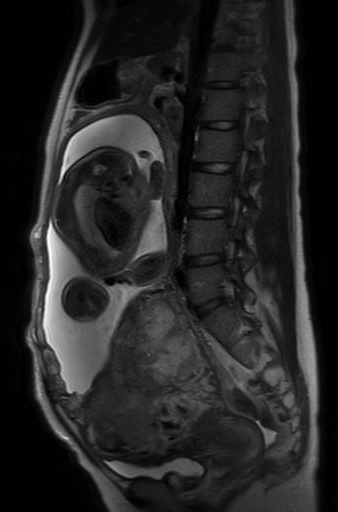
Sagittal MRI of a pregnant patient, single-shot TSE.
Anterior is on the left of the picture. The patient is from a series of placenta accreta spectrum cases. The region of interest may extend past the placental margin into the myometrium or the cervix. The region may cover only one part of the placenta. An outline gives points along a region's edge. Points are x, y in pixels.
{"placental region of interest": "outline 165,289 217,379 221,410 251,418 261,429 262,448 236,467 186,457 150,468 104,460 52,396 53,388 71,395 91,390 126,309 143,292"}
The region fills about 12% of the picture.